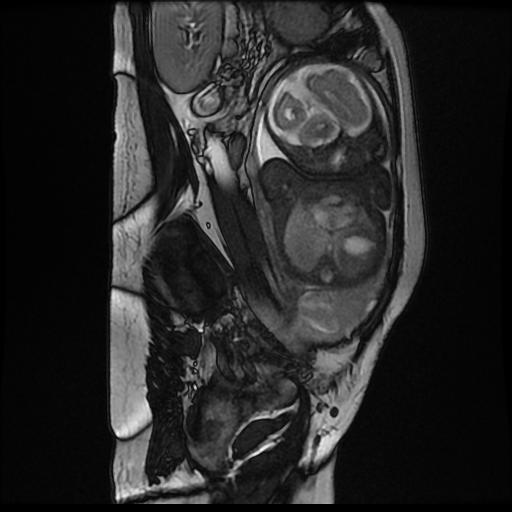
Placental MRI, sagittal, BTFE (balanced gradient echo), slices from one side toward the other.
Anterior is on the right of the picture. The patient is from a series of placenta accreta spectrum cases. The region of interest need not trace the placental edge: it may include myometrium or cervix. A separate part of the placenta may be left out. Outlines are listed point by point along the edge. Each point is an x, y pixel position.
Image 1: region of interest for placenta accreta, outline (388, 263) (355, 286) (303, 291) (292, 314) (297, 334) (310, 344) (327, 343) (358, 325) (380, 291).
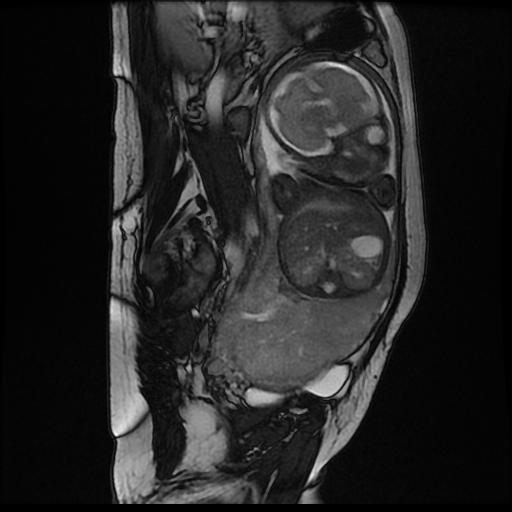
Image 2: region of interest, outline (260, 145) (254, 157) (261, 236) (248, 280) (229, 301) (212, 335) (210, 366) (213, 375) (230, 389) (240, 392) (251, 385) (281, 393) (318, 381) (364, 341) (389, 300) (399, 251) (398, 230) (397, 224) (380, 286) (353, 298) (307, 299) (283, 280) (270, 179).
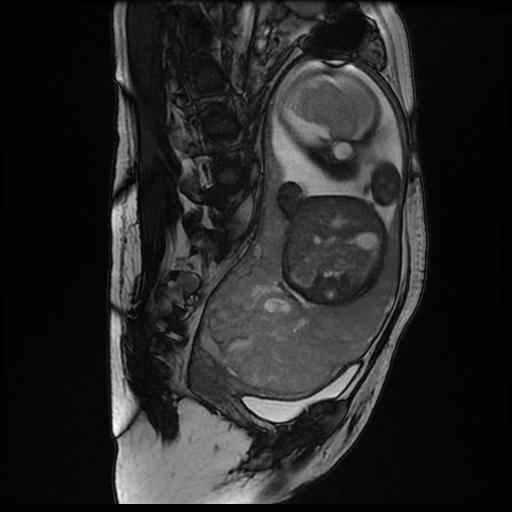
Image 3: region of interest, outline (273, 157) (264, 157) (256, 236) (210, 293) (195, 335) (189, 375) (194, 391) (206, 399) (304, 399) (356, 361) (395, 299) (401, 210) (379, 278) (366, 296) (341, 308) (306, 310) (288, 295) (281, 284) (285, 219) (277, 205) (283, 169).
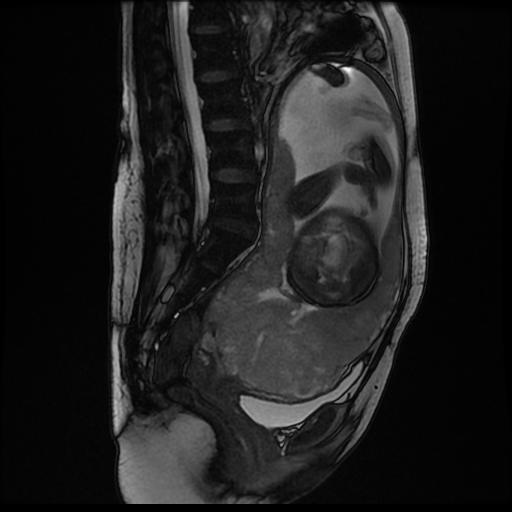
Image 4: region of interest, outline (281, 139) (271, 142) (263, 233) (212, 298) (191, 352) (191, 375) (227, 401) (245, 392) (292, 405) (329, 393) (373, 345) (400, 289) (399, 196) (382, 246) (381, 273) (363, 303) (322, 313) (278, 295) (279, 264) (292, 231) (288, 195) (294, 179) (289, 147).
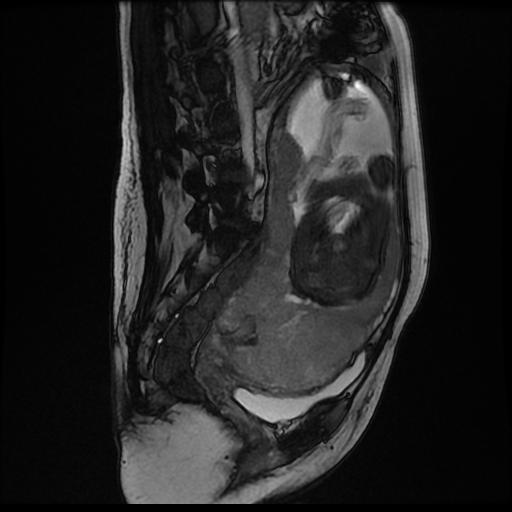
Image 5: region of interest, outline (275, 117) (267, 142) (265, 241) (253, 270) (221, 310) (195, 358) (203, 380) (223, 395) (236, 385) (273, 397) (318, 392) (344, 371) (390, 309) (397, 291) (397, 211) (393, 211) (388, 226) (380, 282) (362, 299) (349, 308) (317, 307) (290, 291) (286, 257) (298, 149).
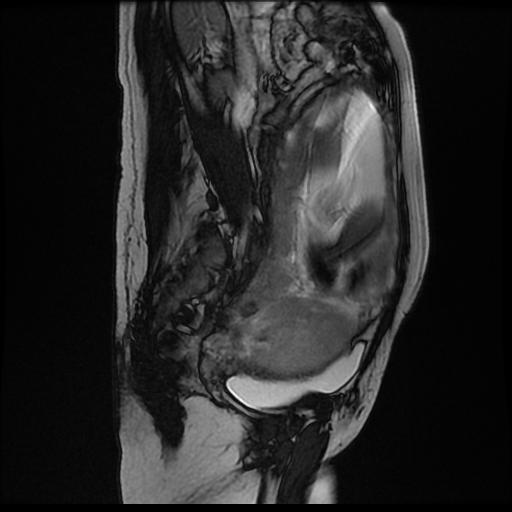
Image 6: region of interest, outline (311, 101) (277, 143) (269, 166) (270, 239) (262, 265) (199, 351) (203, 366) (225, 378) (239, 370) (262, 383) (317, 378) (348, 355) (394, 283) (397, 216) (390, 196) (382, 245) (348, 293) (310, 295) (293, 278) (314, 134).
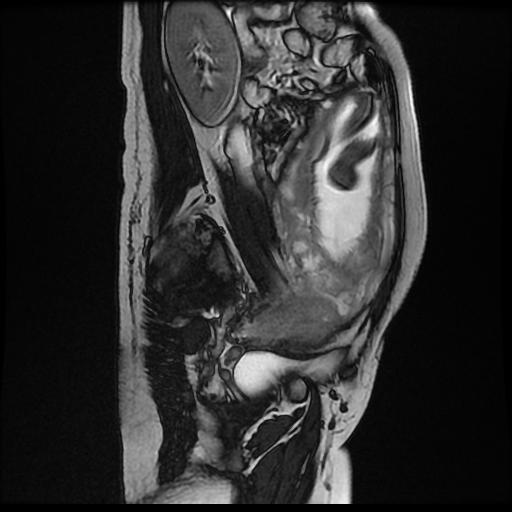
Image 7: region of interest, outline (333, 107) (319, 111) (283, 165) (275, 196) (284, 285) (278, 297) (232, 334) (240, 346) (325, 341) (359, 313) (382, 277) (392, 242) (394, 211) (393, 159) (383, 133) (368, 182) (366, 218) (343, 260) (327, 251) (315, 220) (315, 150).